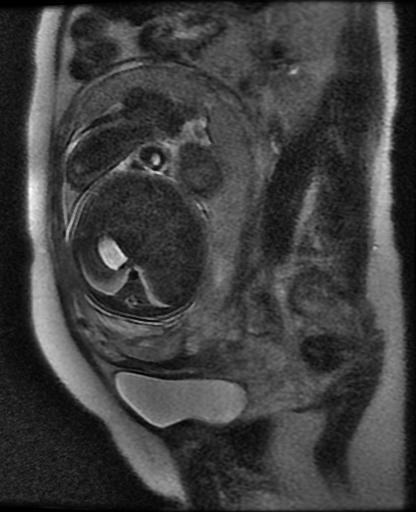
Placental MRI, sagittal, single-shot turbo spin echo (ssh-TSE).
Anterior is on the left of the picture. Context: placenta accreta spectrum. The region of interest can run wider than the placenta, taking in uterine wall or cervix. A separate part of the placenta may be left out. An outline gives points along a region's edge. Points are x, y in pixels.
Region of interest for placenta accreta: outline (145, 59) (179, 65) (217, 80) (240, 103) (261, 135) (263, 185) (247, 242) (245, 310) (239, 336) (235, 346) (206, 362) (157, 365) (136, 360) (115, 347) (114, 336) (139, 339) (180, 330) (197, 305) (214, 248) (211, 205) (226, 176) (210, 139) (208, 119) (182, 98) (136, 86) (97, 122) (79, 132) (60, 133) (75, 95) (88, 80) (117, 64).
At its thickest the region measures about 15% of its long extent.